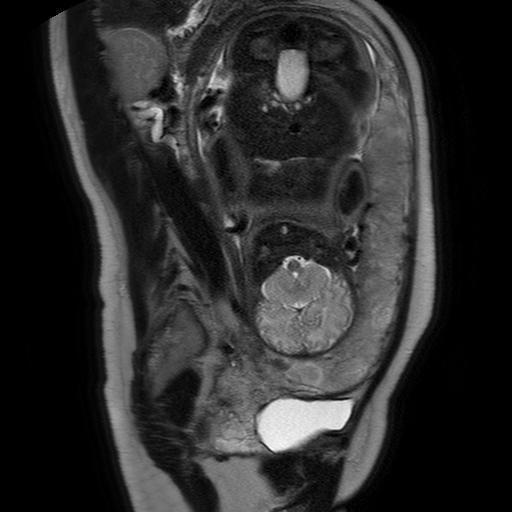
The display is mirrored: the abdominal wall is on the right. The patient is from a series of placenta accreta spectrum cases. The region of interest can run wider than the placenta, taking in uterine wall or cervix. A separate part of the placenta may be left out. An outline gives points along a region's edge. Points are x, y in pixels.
MRI of the pelvis in pregnancy, sagittal plane, single-shot fast spin echo.
From top to bottom the placenta accreta region of interest covers roughly 60% of the picture. It is at most about 15% as thick as it is long.
Position of the placenta accreta region of interest: outline (382, 78) (380, 106) (371, 122) (373, 135) (366, 143) (372, 193) (362, 230) (361, 302) (356, 325) (339, 348) (317, 362) (298, 361) (265, 348) (287, 388) (300, 395) (336, 394) (374, 372) (389, 352) (409, 251) (413, 137) (403, 99).